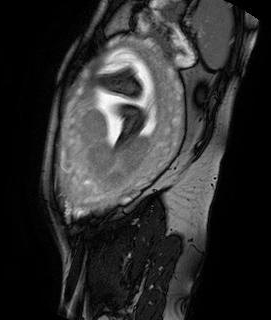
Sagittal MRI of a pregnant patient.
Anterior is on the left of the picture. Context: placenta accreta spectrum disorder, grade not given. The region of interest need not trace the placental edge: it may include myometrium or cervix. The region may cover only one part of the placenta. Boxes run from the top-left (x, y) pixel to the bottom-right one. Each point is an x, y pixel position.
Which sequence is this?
Balanced steady-state free precession.
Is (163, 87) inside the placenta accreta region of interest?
No, it is outside.
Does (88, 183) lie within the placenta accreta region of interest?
Yes.
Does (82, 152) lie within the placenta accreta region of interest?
Yes, it is inside.
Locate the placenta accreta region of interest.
Placenta accreta region of interest: box (59, 110) to (148, 214).